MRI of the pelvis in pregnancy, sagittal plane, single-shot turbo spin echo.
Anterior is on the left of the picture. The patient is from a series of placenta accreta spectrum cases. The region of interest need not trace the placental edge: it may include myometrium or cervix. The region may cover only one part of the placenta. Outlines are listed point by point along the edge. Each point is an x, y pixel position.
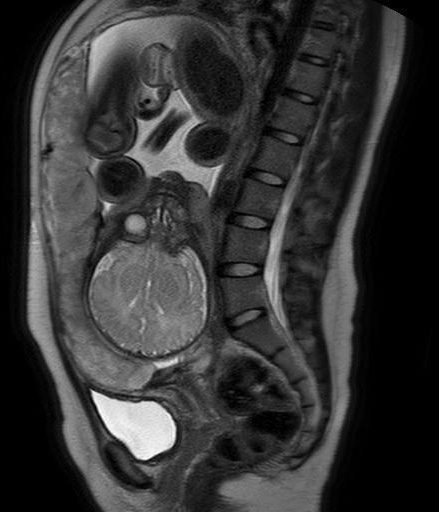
Region of interest for placenta accreta: outline (87, 39) (81, 141) (97, 195) (97, 213) (92, 220) (96, 230) (83, 266) (82, 284) (90, 328) (113, 353) (135, 364) (150, 363) (158, 370) (173, 370) (214, 355) (206, 381) (213, 398) (232, 420) (207, 437) (162, 398) (105, 391) (84, 378) (66, 345) (42, 214) (40, 134) (54, 69) (69, 50).
The region fills about 8% of the picture. From top to bottom the region covers roughly 80% of the picture.